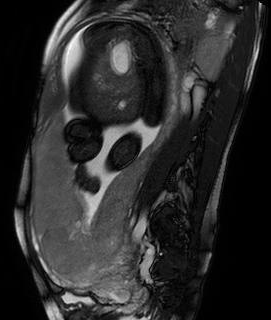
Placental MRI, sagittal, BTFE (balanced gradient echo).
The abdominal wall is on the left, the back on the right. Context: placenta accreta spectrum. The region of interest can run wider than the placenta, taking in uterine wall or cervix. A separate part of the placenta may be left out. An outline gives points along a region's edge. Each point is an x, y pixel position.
{"region of interest for placenta accreta": "outline (61, 111) (61, 131) (87, 230) (111, 182) (151, 146) (127, 226) (136, 286) (124, 303) (98, 302) (88, 294) (74, 295) (55, 284) (34, 247) (29, 228) (33, 166)"}
The region takes up about 14% of the picture's area. It spans about 60% of the picture's height.